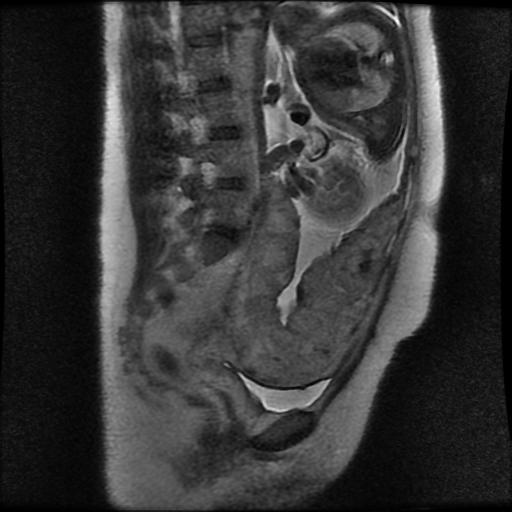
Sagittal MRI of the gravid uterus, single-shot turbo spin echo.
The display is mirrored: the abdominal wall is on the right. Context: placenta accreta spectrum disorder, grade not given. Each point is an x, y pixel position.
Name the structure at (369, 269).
Placenta.
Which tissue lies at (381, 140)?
Fetal limb.
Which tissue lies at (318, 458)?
Subcutaneous fat.
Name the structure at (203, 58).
Maternal vertebral body.
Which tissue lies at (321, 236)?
Amniotic fluid.